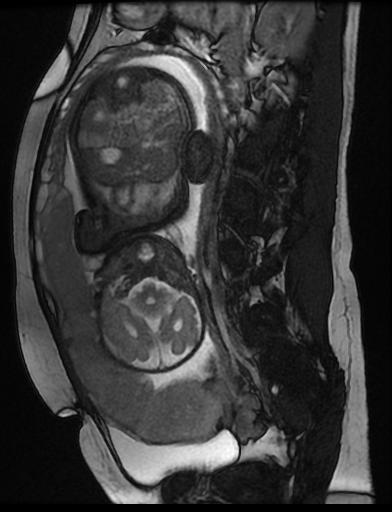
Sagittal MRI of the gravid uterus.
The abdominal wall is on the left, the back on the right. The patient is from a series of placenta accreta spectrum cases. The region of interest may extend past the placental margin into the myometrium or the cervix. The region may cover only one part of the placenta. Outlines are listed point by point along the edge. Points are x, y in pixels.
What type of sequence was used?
Balanced turbo field echo.
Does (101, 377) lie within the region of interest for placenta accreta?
Yes, it is inside.
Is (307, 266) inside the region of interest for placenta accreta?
No.
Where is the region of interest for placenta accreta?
Region of interest for placenta accreta: outline (60, 190) (69, 192) (71, 252) (91, 291) (104, 351) (124, 369) (144, 375) (153, 392) (179, 381) (207, 384) (223, 350) (236, 393) (230, 427) (202, 441) (161, 444) (134, 437) (101, 412) (70, 359) (36, 256) (37, 218) (47, 197).